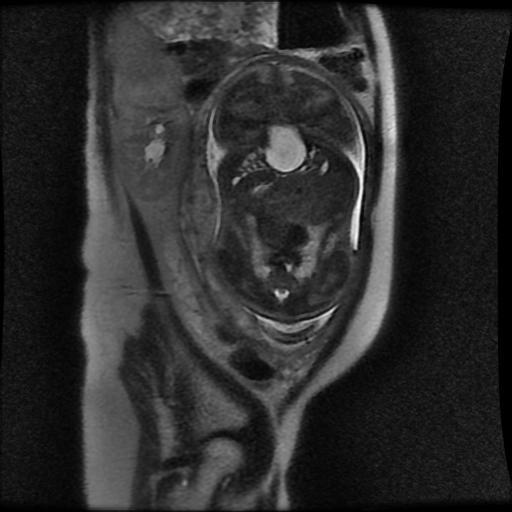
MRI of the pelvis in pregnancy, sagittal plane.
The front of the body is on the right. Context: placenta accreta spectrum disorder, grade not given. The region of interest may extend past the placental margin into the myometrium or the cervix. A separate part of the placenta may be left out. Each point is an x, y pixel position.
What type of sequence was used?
Single-shot turbo spin echo.
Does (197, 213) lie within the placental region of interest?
Yes, it lies within the region.
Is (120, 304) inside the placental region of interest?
No, it lies outside the region.
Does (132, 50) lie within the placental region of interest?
No.